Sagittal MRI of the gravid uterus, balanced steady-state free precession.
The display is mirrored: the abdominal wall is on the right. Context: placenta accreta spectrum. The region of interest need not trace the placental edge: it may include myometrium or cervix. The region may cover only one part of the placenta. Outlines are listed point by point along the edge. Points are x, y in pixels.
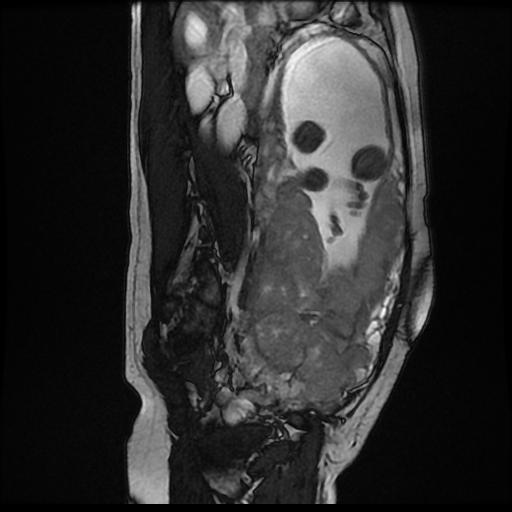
Placenta accreta region of interest: outline 278,97 256,163 256,254 234,327 234,351 250,379 278,404 322,407 357,389 373,369 398,276 399,200 389,171 367,217 355,273 333,270 326,284 314,217 283,161.
- The region takes up about 10% of the picture's area.